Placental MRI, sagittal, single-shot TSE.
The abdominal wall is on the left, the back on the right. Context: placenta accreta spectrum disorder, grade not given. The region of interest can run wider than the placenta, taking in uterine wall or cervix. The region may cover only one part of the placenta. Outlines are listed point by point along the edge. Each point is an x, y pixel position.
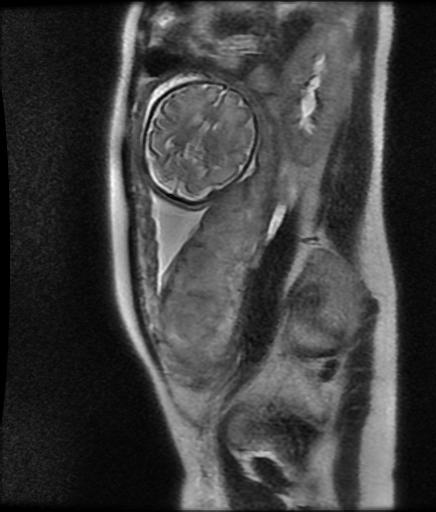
Measurements: The placental region of interest is at most about 35% as thick as it is long. From top to bottom the region covers roughly 45% of the picture.
Placental region of interest: outline 271,167 238,359 225,382 195,389 175,376 156,346 169,280 213,205.